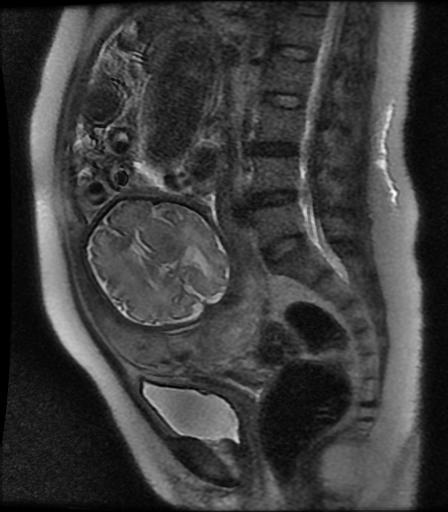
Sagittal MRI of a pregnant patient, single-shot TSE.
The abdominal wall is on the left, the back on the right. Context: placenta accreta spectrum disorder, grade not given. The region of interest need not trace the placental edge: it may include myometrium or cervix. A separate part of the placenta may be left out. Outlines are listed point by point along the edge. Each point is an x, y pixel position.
The placental region of interest spans about 40% of the picture's height.
{"placental region of interest": "outline 229,190 238,221 267,278 255,366 275,368 254,400 215,390 195,377 149,372 131,364 97,323 76,271 120,323 166,335 188,332 225,307 237,289 239,262 219,217 218,195"}